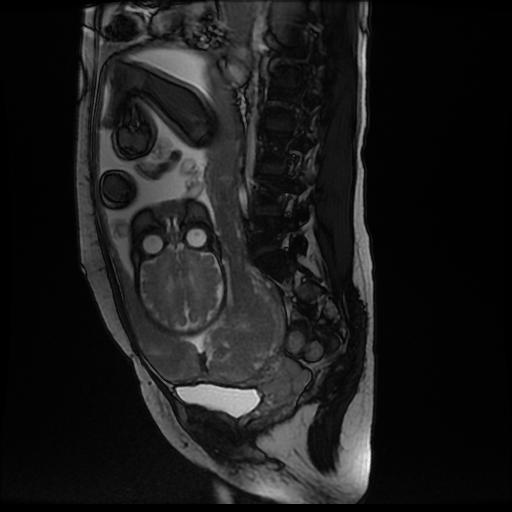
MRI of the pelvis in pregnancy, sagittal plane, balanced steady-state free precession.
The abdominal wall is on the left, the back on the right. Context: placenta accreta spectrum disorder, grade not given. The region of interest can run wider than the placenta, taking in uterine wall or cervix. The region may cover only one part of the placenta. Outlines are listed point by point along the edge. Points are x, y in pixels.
Region of interest for placenta accreta: outline 212,65 232,88 237,102 243,165 236,193 244,249 252,264 279,289 284,320 282,352 312,376 290,402 275,401 266,392 249,387 166,381 137,343 125,313 119,262 147,322 197,351 207,350 206,335 234,306 230,266 219,240 205,177 212,148 223,134.
The region spans about 65% of the picture's height. It fills about 7% of the picture.